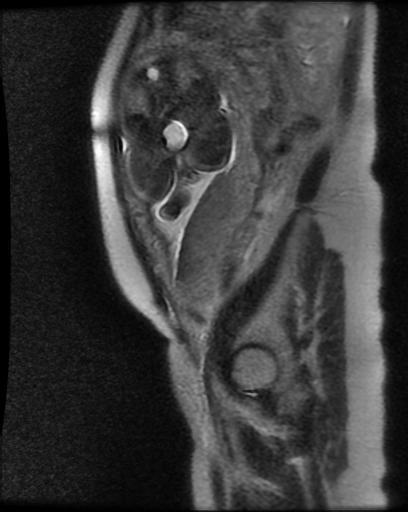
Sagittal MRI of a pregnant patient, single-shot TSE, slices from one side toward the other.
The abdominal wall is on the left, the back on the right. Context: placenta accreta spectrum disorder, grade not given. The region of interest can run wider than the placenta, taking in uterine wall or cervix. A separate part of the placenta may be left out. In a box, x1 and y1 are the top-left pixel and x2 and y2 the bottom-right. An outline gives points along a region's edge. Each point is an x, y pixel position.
Image 1: region of interest for placenta accreta, outline 247,146 253,149 261,166 254,199 222,264 214,312 180,307 159,280 139,244 123,185 135,199 144,203 163,248 173,287 192,218 215,178 227,171 238,153.
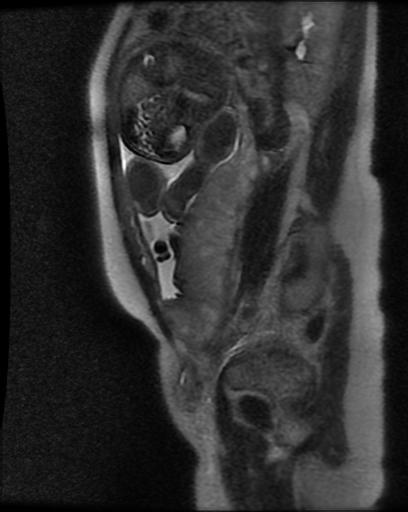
Image 2: region of interest, outline 247,145 256,148 258,174 240,244 238,291 222,333 199,347 172,335 155,306 182,297 178,262 188,217 214,171.
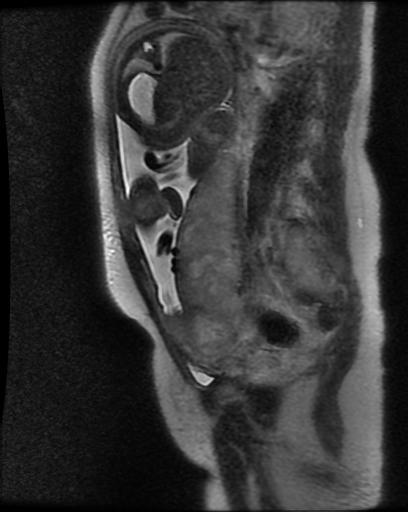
Image 3: region of interest, box x1=163 y1=143 x2=259 y2=373.
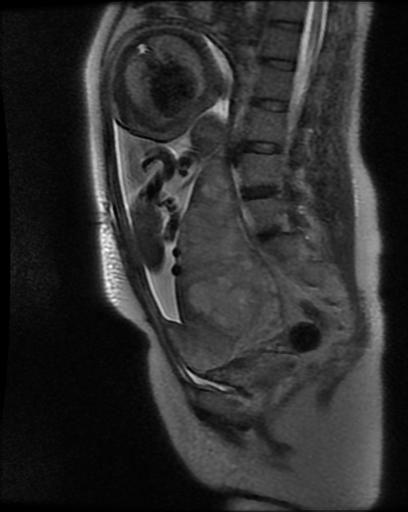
Image 4: region of interest, outline 219,156 228,160 243,230 280,298 275,333 245,352 290,357 296,367 275,387 237,387 198,376 163,324 183,324 182,224 199,174.
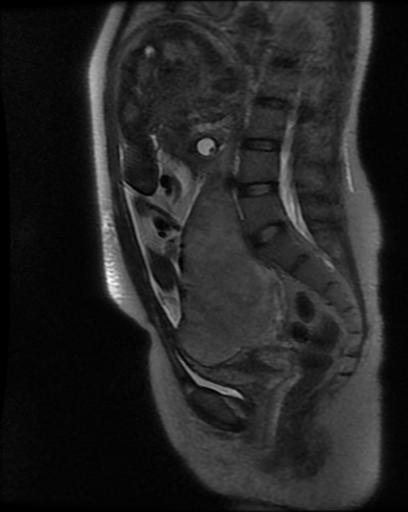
Image 5: region of interest, outline 231,155 229,185 241,231 249,249 278,270 285,301 279,331 261,348 291,350 293,371 276,388 210,379 194,371 173,338 182,327 184,231 206,180.
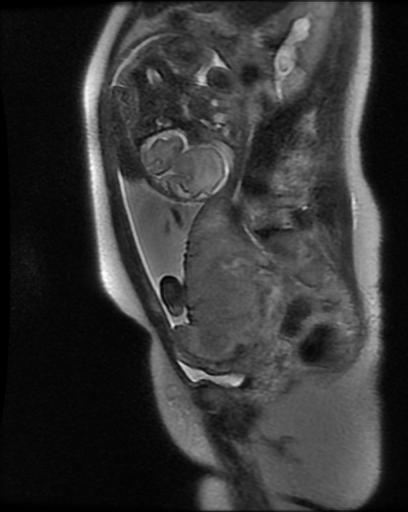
Image 6: region of interest, box x1=170 y1=189 x2=284 y2=374.
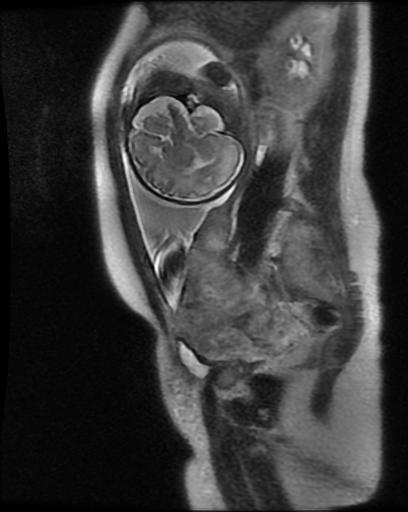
Image 7: region of interest, box x1=177 y1=204 x2=266 y2=364.
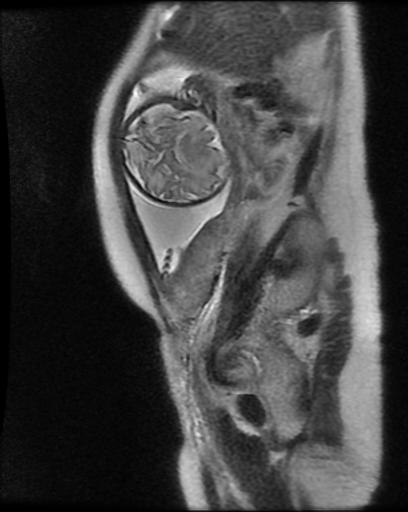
Image 8: region of interest, outline 224,213 223,244 212,287 200,314 177,321 164,308 158,292 181,268 199,231.